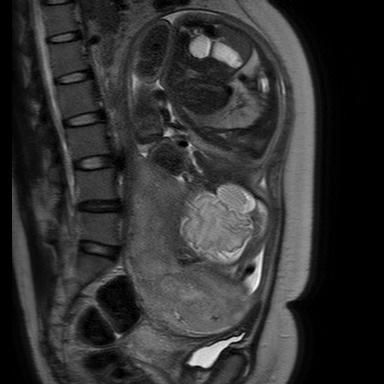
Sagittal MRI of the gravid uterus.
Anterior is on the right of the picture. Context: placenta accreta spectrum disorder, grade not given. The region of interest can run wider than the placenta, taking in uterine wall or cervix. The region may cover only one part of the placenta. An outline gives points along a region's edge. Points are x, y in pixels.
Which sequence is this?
Single-shot turbo spin echo.
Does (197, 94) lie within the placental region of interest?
No, it is outside.
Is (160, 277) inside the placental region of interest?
Yes, it lies within the region.
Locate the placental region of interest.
Placental region of interest: outline (132, 151) (123, 153) (123, 163) (125, 254) (143, 316) (135, 326) (142, 339) (165, 350) (188, 350) (232, 331) (259, 299) (256, 292) (244, 292) (215, 270) (182, 259) (170, 237) (175, 179) (146, 165).